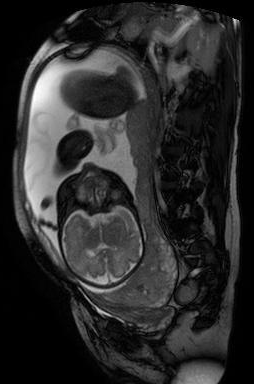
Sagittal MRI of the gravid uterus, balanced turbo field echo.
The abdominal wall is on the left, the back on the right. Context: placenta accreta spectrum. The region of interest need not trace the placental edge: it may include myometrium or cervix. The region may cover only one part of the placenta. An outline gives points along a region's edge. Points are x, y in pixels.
- From top to bottom the placenta accreta region of interest covers roughly 60% of the picture.
Position of the placenta accreta region of interest: outline (146, 99) (161, 100) (158, 153) (150, 179) (160, 224) (170, 241) (178, 271) (165, 304) (172, 306) (170, 317) (163, 327) (147, 332) (96, 304) (83, 287) (94, 294) (124, 287) (140, 267) (146, 252) (149, 235) (139, 215) (137, 163) (131, 152) (128, 130) (129, 112) (140, 100).